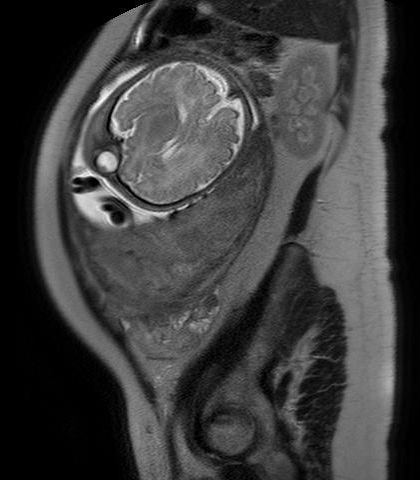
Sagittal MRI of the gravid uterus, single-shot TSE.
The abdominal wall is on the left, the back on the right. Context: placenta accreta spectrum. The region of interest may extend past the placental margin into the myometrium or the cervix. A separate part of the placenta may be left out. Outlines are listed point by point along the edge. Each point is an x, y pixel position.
Placenta accreta region of interest: outline 266,126 272,154 267,188 253,226 207,296 152,315 105,287 79,244 72,212 105,230 180,215 249,161.
The region fills about 8% of the picture. At its thickest the region measures about 40% of its long extent.